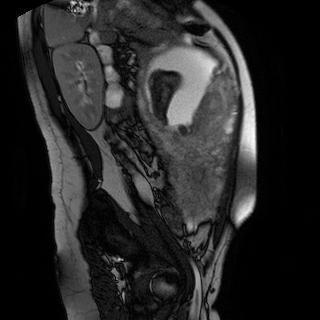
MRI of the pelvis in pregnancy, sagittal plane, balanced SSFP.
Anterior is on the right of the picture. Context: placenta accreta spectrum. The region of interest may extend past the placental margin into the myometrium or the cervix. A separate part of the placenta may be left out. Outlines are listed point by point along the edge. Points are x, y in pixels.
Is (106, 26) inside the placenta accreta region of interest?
No, it lies outside the region.
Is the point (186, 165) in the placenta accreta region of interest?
Yes.
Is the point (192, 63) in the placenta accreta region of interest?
No.
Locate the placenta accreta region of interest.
Placenta accreta region of interest: outline 226,68 210,85 191,130 183,136 176,128 164,130 147,111 146,100 138,96 172,200 190,233 212,218 224,188 238,102 237,86.